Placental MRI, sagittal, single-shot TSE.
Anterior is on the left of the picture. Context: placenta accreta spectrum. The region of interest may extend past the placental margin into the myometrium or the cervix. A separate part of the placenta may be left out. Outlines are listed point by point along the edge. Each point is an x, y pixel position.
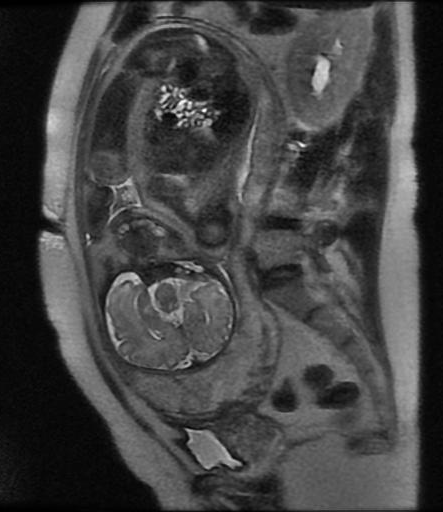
Placental region of interest: outline (239, 44) (249, 49) (267, 72) (286, 126) (248, 266) (253, 292) (271, 310) (278, 326) (278, 356) (255, 409) (259, 417) (282, 426) (275, 447) (258, 461) (233, 453) (209, 427) (177, 423) (117, 371) (120, 364) (147, 376) (191, 374) (218, 362) (236, 344) (240, 295) (228, 270) (261, 118).
- The region fills about 7% of the picture.
- It is at most about 15% as thick as it is long.